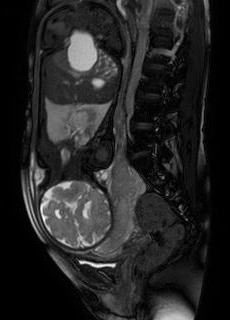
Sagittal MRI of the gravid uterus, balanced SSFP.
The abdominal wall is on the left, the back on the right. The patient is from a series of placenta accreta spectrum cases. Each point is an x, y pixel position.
Fetal limb: (96, 22).
Fetal trunk: (50, 86).
Maternal vertebral body: (149, 156).
Fetal face or neck: (84, 165).
Fetal brain: (83, 195).
Rectum or sigmoid colon: (159, 209) and (149, 287).